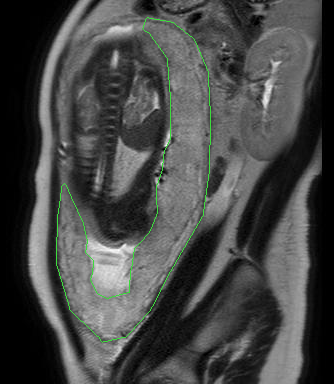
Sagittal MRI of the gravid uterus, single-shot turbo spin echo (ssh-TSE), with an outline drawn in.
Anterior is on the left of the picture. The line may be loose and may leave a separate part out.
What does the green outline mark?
The placental region of interest. From top to bottom the region covers roughly 85% of the picture.